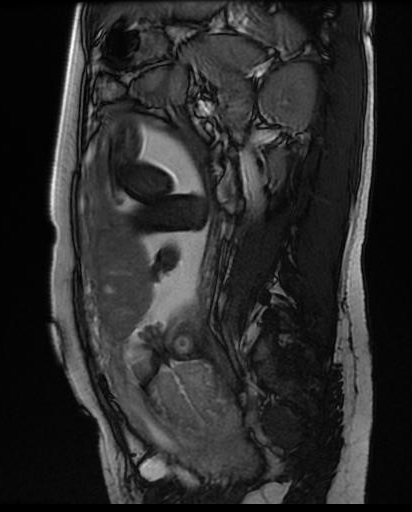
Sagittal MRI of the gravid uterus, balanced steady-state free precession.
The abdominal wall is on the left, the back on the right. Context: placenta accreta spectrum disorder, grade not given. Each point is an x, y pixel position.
Paraspinal muscle: (308, 180) and (315, 245).
Placenta: (111, 238).
Amniotic fluid: (177, 289).
Gluteal muscle: (317, 427).